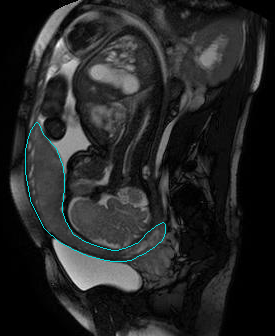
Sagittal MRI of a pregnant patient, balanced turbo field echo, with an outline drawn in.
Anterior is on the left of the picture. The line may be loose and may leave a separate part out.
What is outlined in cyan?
The region of interest for placenta accreta. It takes up about 4% of the picture's area. From top to bottom the region covers roughly 40% of the picture.